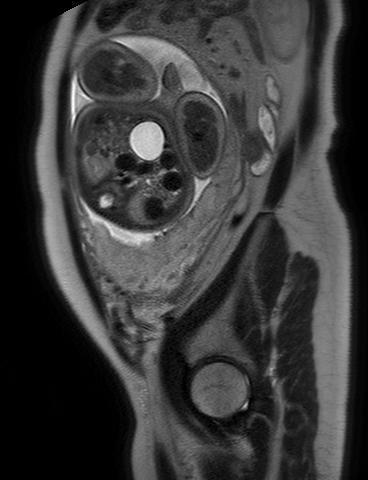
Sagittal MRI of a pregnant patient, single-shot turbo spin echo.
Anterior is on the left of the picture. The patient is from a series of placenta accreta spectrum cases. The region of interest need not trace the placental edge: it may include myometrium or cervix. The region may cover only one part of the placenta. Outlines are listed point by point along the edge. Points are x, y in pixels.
- The placenta accreta region of interest fills about 7% of the picture.
Placenta accreta region of interest: outline (229, 113) (241, 142) (244, 190) (194, 273) (180, 311) (160, 338) (123, 338) (115, 330) (84, 256) (78, 193) (95, 227) (111, 243) (132, 254) (145, 253) (186, 221) (214, 186) (227, 156).